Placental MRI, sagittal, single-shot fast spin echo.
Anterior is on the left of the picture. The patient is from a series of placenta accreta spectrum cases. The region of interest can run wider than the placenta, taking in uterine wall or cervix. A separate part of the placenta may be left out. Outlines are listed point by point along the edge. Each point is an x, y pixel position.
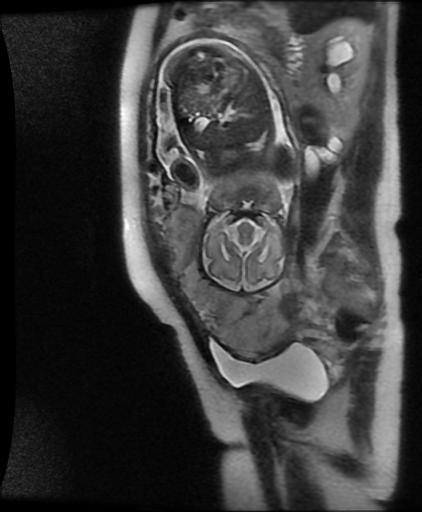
Region of interest for placenta accreta: outline 155,195 192,208 204,221 200,262 206,280 225,296 261,299 273,295 287,278 297,237 303,292 297,332 284,349 255,362 236,358 198,322 157,249 151,219.
The region takes up about 5% of the picture's area.